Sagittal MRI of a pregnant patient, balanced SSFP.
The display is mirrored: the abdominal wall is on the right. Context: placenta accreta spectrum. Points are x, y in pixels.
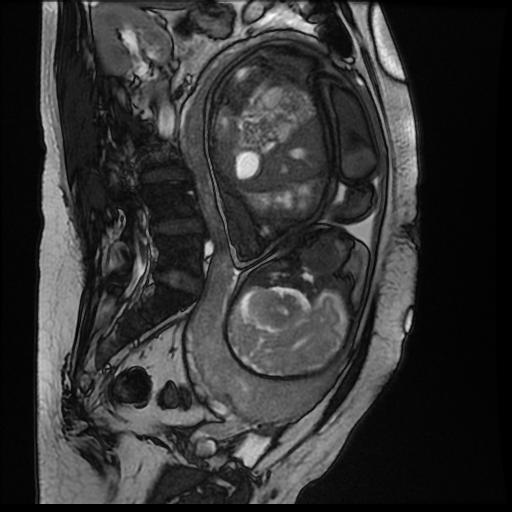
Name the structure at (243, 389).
Placenta.
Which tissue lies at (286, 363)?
Fetal brain.
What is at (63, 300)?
Subcutaneous fat.
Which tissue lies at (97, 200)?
Paraspinal muscle.
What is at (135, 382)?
Rectum or sigmoid colon.